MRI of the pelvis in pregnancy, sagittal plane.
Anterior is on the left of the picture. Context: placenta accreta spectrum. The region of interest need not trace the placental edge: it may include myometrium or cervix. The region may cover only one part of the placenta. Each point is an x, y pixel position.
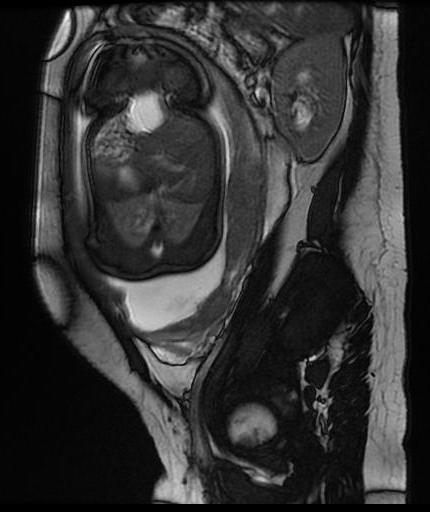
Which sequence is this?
Balanced turbo field echo.
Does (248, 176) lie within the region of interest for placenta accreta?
Yes, it lies within the region.
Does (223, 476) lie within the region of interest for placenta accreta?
No, it lies outside the region.
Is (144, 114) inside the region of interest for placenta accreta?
No, it is outside.